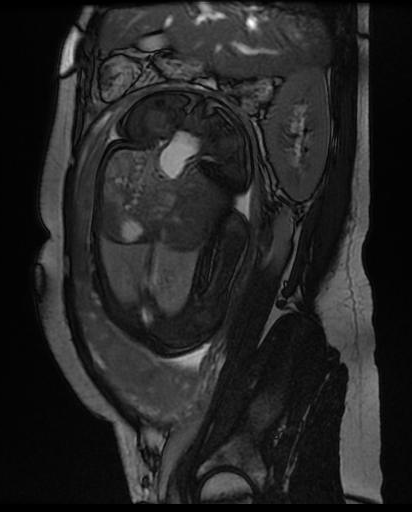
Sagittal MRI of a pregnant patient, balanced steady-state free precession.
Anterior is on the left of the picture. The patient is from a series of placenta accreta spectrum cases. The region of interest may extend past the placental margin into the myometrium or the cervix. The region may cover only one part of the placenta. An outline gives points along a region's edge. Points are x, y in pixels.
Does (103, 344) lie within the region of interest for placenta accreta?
Yes, it is inside.
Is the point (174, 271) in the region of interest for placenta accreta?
No, it lies outside the region.
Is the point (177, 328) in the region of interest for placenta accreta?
No, it is outside.
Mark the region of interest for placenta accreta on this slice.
Region of interest for placenta accreta: outline 93,131 104,131 88,224 88,270 94,295 107,323 128,342 168,368 208,375 201,397 183,415 155,419 135,411 103,380 89,359 74,283 72,247 83,145.